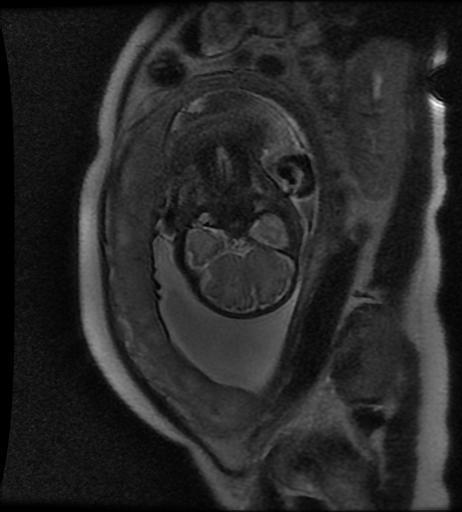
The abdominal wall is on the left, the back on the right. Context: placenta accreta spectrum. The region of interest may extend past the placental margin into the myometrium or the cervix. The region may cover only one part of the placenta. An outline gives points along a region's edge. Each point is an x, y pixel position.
MRI of the pelvis in pregnancy, sagittal plane, single-shot TSE.
Position of the placenta accreta region of interest: outline 116,168 145,228 175,357 218,387 269,404 244,429 204,431 176,409 139,366 116,320 106,222.
The region takes up about 5% of the picture's area. It spans about 50% of the picture's height.